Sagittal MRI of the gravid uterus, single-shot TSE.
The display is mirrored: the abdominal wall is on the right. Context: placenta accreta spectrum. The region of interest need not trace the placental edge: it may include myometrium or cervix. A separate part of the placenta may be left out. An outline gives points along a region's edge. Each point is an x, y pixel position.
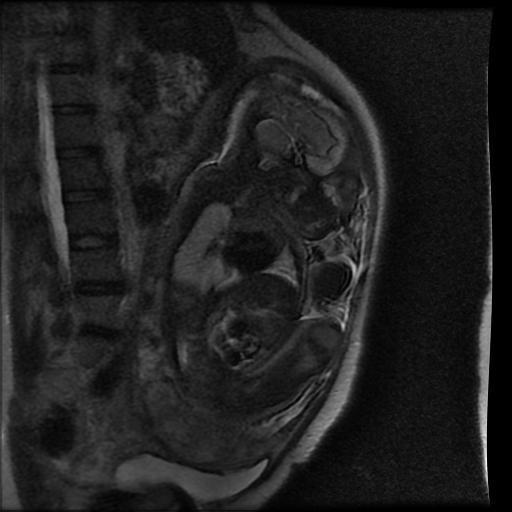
Measurements: The region of interest for placenta accreta fills about 3% of the picture.
Position of the region of interest for placenta accreta: outline 160,379 138,381 135,395 152,432 175,461 212,473 235,473 260,461 290,429 227,427 197,413.